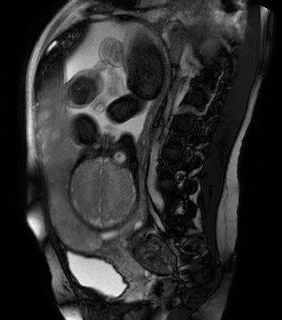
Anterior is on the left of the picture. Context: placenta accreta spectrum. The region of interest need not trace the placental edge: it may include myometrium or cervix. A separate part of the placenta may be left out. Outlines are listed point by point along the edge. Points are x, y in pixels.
Placental MRI, sagittal, balanced turbo field echo.
Placenta accreta region of interest: outline 57,74 61,74 61,100 67,135 76,148 66,178 65,197 77,222 101,239 101,246 94,251 71,250 52,228 38,152 36,116 39,98 45,85.
Measurements: At its thickest the region measures about 20% of its long extent.